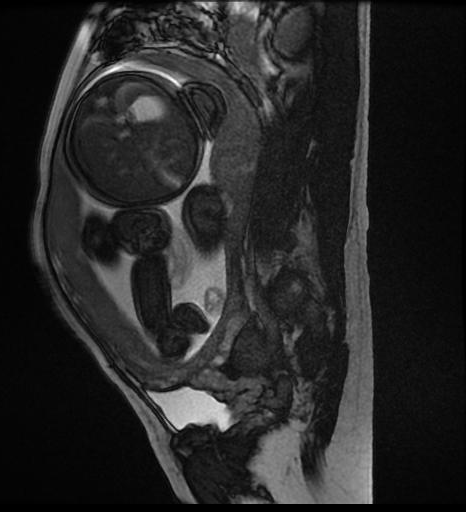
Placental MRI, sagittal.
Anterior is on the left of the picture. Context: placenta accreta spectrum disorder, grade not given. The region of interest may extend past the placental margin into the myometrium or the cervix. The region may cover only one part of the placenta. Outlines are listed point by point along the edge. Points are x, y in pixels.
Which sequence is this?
BTFE (balanced gradient echo).
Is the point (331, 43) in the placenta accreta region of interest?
No, it is outside.
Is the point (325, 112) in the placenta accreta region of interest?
No.
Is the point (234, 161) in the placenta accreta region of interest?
Yes, it is inside.
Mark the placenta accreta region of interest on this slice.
Placenta accreta region of interest: outline 153,50 184,52 214,64 252,103 259,125 256,173 241,235 243,291 249,313 217,368 214,383 200,388 189,383 154,388 119,366 60,285 48,239 52,168 59,163 78,200 80,256 155,357 164,363 184,364 220,323 228,297 225,224 233,198 213,175 211,155 229,112 229,101 210,80 141,55.